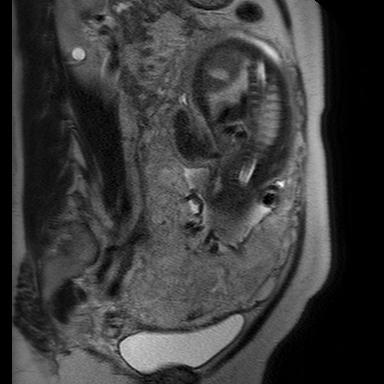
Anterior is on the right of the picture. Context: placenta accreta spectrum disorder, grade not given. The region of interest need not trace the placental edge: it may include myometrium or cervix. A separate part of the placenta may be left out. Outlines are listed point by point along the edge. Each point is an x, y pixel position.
Sagittal MRI of a pregnant patient, single-shot fast spin echo.
Region of interest for placenta accreta: outline 152,122 137,151 146,197 143,237 121,300 98,317 106,340 111,341 119,342 144,328 196,327 256,303 270,292 298,228 297,174 241,247 224,254 207,252 190,230 185,173.
The region spans about 55% of the picture's height.